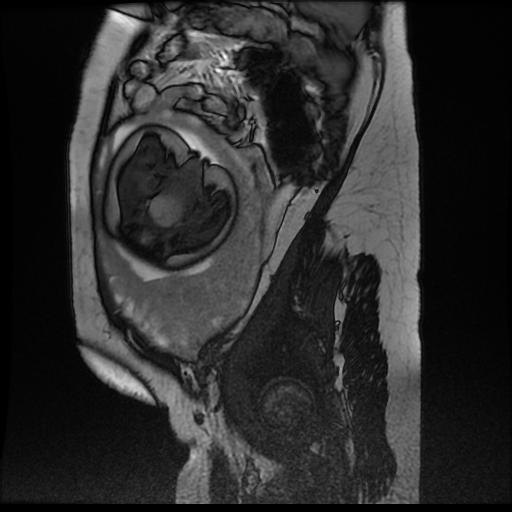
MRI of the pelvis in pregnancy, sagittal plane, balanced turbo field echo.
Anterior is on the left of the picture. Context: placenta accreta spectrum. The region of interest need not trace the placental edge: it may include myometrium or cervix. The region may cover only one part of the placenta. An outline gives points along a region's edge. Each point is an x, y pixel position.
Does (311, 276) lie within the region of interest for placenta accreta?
No, it lies outside the region.
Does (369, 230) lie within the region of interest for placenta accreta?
No, it lies outside the region.
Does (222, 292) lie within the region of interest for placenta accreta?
Yes, it lies within the region.
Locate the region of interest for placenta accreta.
Region of interest for placenta accreta: outline (198, 124) (243, 158) (256, 187) (262, 246) (253, 293) (241, 320) (208, 340) (194, 361) (170, 353) (145, 336) (114, 303) (98, 228) (137, 278) (188, 279) (204, 270) (232, 235) (242, 201) (235, 172) (200, 133).